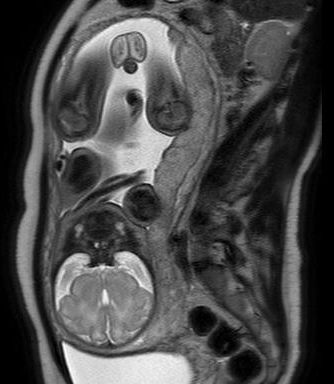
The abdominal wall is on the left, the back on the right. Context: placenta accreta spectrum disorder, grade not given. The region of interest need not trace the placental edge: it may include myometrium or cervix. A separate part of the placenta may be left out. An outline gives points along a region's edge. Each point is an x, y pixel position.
Placental MRI, sagittal, single-shot TSE.
- The region of interest for placenta accreta spans about 80% of the picture's height.
- It fills about 7% of the picture.
Region of interest for placenta accreta: outline (180, 42) (195, 44) (212, 67) (219, 86) (218, 114) (215, 138) (206, 163) (168, 236) (168, 252) (186, 283) (186, 325) (170, 342) (157, 349) (145, 350) (140, 342) (158, 313) (157, 274) (149, 235) (161, 214) (161, 198) (155, 187) (156, 173) (163, 154) (178, 136) (191, 129) (194, 117) (179, 67) (177, 49).